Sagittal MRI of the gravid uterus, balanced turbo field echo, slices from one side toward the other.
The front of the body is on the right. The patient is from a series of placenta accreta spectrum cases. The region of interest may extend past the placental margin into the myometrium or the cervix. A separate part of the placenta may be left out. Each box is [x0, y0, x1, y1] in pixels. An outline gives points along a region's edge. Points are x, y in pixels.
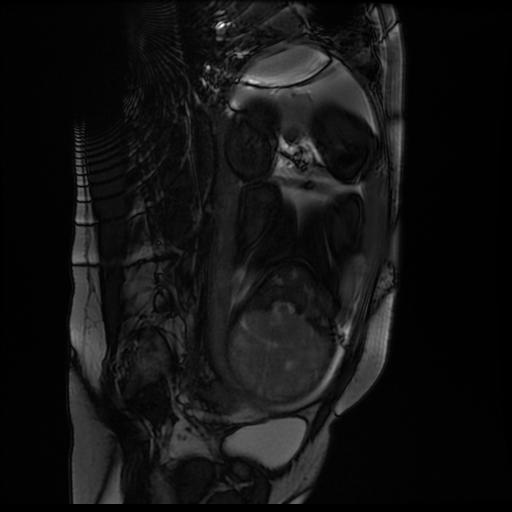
Image 1: placenta accreta region of interest, outline 224,110 214,120 219,153 220,212 207,330 212,361 225,386 236,393 223,363 224,320 230,290 230,242 237,187 221,152 226,123.
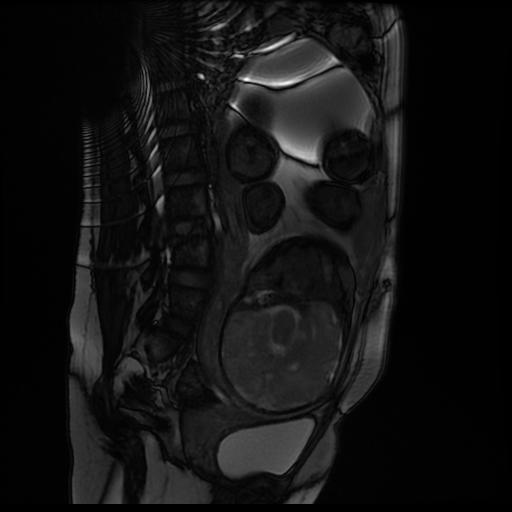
Image 2: region of interest, outline 214,133 208,136 221,199 221,210 211,293 201,334 201,361 219,390 235,409 237,406 229,400 214,357 219,323 227,294 243,267 248,236 219,140.
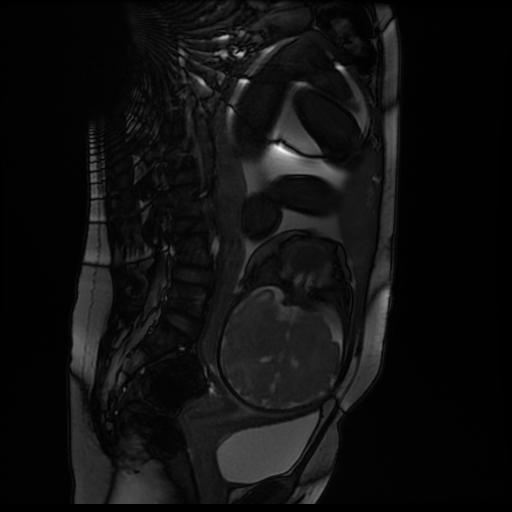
Image 3: region of interest, outline 371,149 346,186 339,220 357,280 354,311 360,306 375,249 382,167.
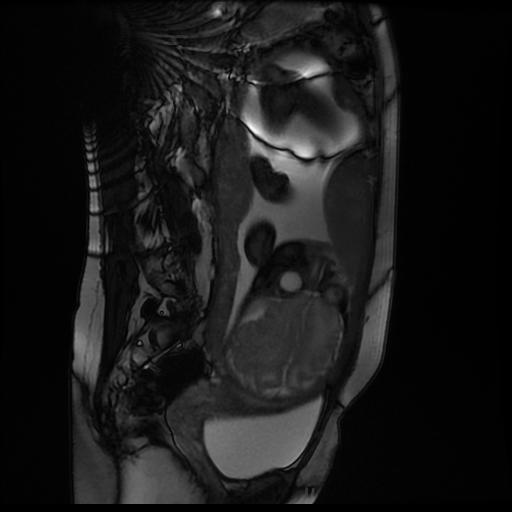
Image 4: region of interest, box [325, 153, 373, 286].
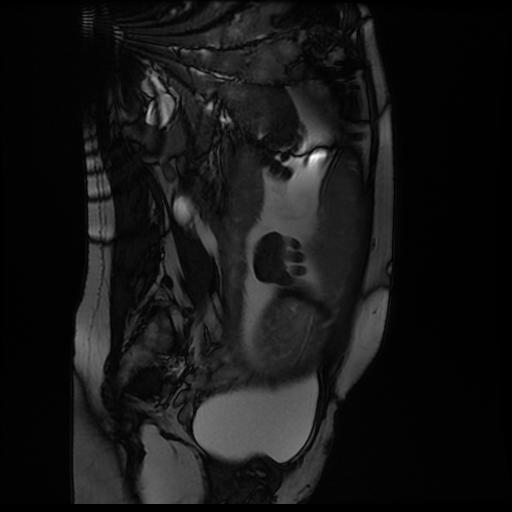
Image 5: region of interest, box [310, 149, 366, 308].
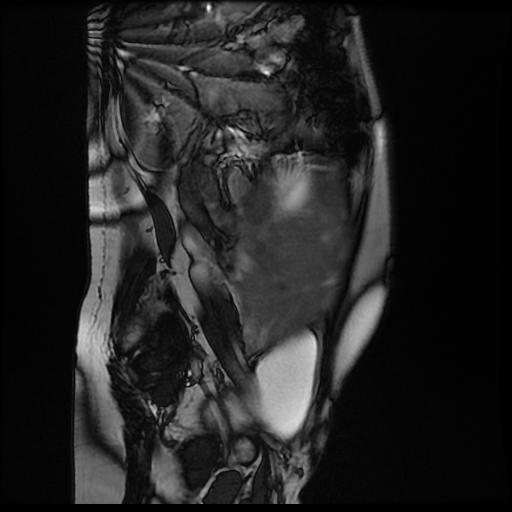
Image 6: region of interest, box [234, 178, 349, 354].
The region is largest on image 6.